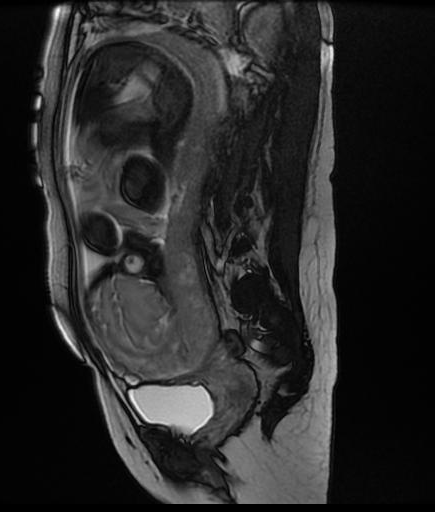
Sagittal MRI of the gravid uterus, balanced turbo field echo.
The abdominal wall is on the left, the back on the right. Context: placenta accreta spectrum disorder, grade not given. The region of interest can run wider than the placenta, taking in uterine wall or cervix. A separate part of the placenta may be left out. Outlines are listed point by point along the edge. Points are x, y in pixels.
The region of interest for placenta accreta fills about 6% of the picture. It is at most about 10% as thick as it is long.
Position of the region of interest for placenta accreta: outline 153,29 198,41 207,47 215,53 228,85 221,119 211,128 208,139 213,166 202,194 203,209 197,231 203,269 220,320 217,342 214,353 194,372 162,381 141,380 137,372 148,362 167,356 181,343 182,333 166,275 165,243 196,110 197,80 182,58 156,42 137,36.